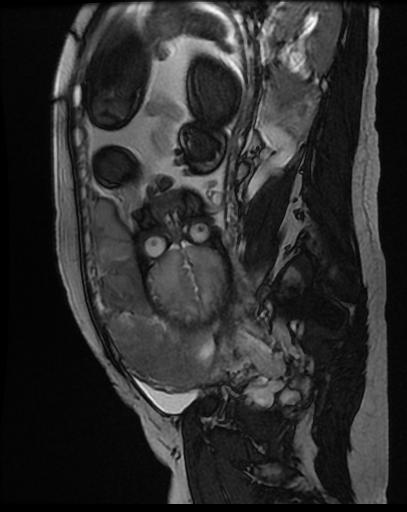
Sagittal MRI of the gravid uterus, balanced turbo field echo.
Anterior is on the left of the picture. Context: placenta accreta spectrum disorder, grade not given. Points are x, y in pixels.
Position of the amniotic fluid: (168, 75).
Position of the fetal limb: (214, 91).
Position of the maternal kidney: (289, 92).
Position of the paraspinal muscle: (332, 142).
Position of the placenta: (101, 214) and (123, 335).
Position of the iliopsoas muscle: (262, 226).
Position of the gluteal muscle: (332, 421).
Position of the subcutaneous fat: (363, 461).